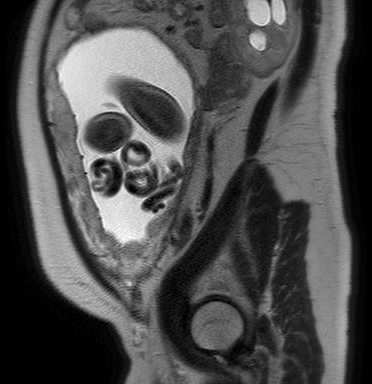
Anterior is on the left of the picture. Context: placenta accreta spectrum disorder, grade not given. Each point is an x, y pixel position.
Sagittal MRI of the gravid uterus, single-shot TSE.
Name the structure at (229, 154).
Iliopsoas muscle.
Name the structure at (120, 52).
Amniotic fluid.
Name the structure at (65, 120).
Placenta.
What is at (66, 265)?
Subcutaneous fat.
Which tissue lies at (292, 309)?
Gluteal muscle.